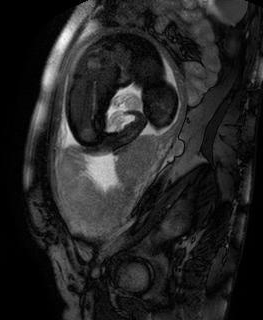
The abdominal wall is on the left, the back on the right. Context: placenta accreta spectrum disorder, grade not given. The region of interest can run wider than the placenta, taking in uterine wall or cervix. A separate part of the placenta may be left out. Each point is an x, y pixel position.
MRI of the pelvis in pregnancy, sagittal plane.
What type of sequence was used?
Balanced turbo field echo.
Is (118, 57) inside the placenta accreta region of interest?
No, it lies outside the region.
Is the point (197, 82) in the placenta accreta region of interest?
No, it is outside.
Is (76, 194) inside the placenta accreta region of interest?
Yes.